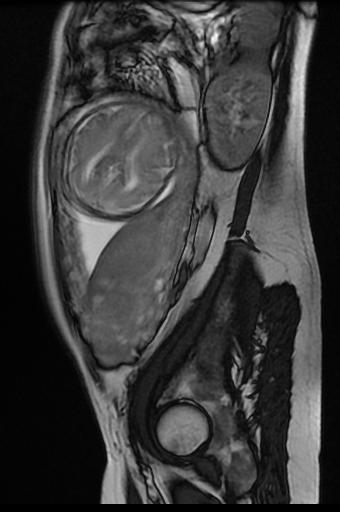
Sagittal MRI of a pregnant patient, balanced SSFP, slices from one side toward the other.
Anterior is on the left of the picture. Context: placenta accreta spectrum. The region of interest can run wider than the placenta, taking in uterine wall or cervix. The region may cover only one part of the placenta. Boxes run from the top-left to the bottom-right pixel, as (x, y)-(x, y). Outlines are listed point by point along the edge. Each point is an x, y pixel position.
Image 1: placental region of interest, outline (195, 179) (164, 319) (132, 363) (103, 368) (79, 325) (104, 250) (128, 223).
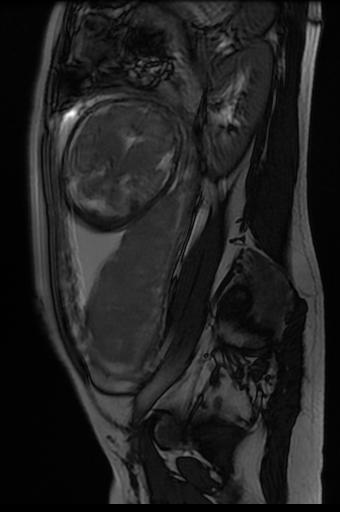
Image 2: region of interest, outline (197, 183) (201, 183) (197, 204) (172, 271) (155, 355) (132, 393) (97, 388) (76, 350) (105, 262) (117, 256) (124, 234) (164, 197).
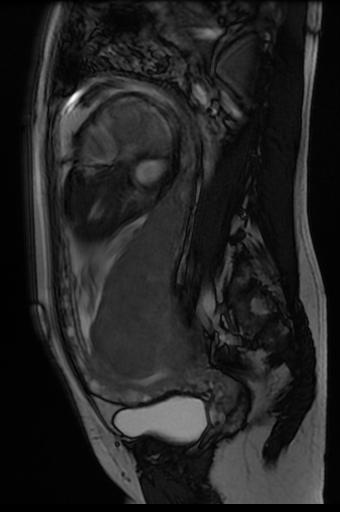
Image 3: region of interest, box (89, 185)-(202, 404).
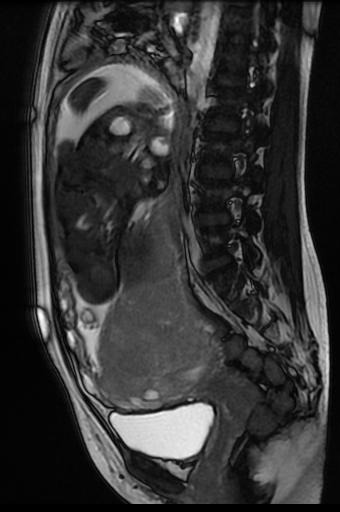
Image 4: region of interest, outline (173, 200) (179, 200) (195, 302) (221, 333) (225, 364) (259, 389) (247, 417) (207, 399) (129, 412) (103, 395) (99, 349) (107, 317) (122, 284) (131, 288) (142, 279) (152, 259) (151, 220).
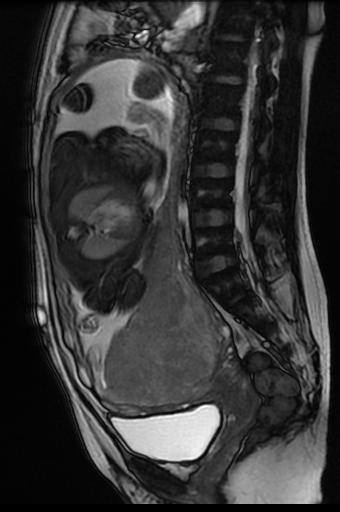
Image 5: region of interest, outline (174, 194) (195, 278) (227, 324) (261, 399) (247, 420) (218, 399) (134, 417) (111, 413) (100, 399) (106, 395) (110, 345) (144, 303) (161, 202).
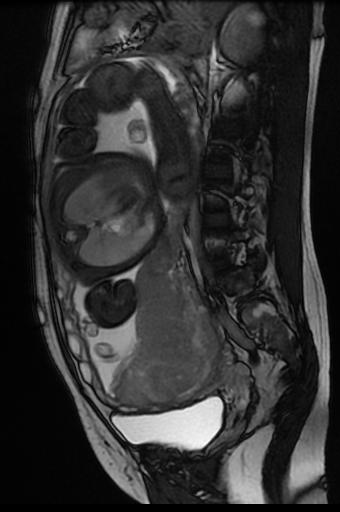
Image 6: region of interest, outline (172, 219) (197, 292) (222, 328) (220, 369) (201, 394) (179, 406) (115, 408) (137, 352) (138, 273).
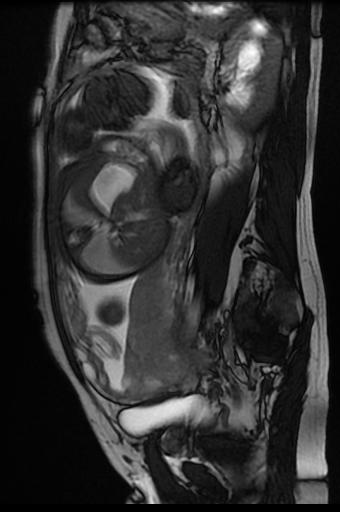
Image 7: region of interest, box (122, 228)-(198, 404).